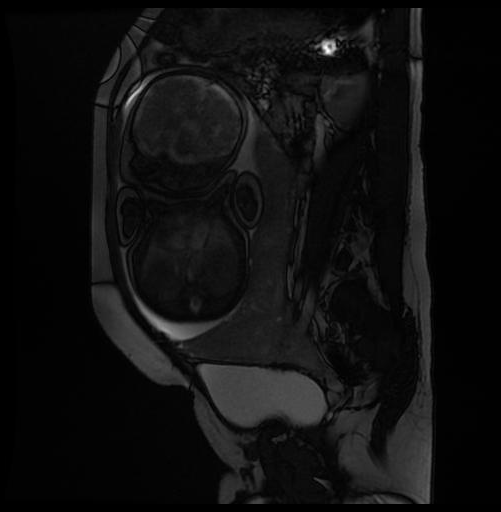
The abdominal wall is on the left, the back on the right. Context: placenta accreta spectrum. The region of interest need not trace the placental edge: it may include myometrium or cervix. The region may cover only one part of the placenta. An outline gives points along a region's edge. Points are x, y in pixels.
MRI of the pelvis in pregnancy, sagittal plane, balanced turbo field echo.
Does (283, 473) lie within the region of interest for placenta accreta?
No, it is outside.
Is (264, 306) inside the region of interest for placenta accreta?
Yes, it lies within the region.
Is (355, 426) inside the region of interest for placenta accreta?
No.
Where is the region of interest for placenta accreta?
Region of interest for placenta accreta: outline 268,127 287,156 298,192 285,292 302,330 313,340 319,361 316,371 218,365 194,356 182,345 232,313 248,283 253,235 264,207 257,144 260,130.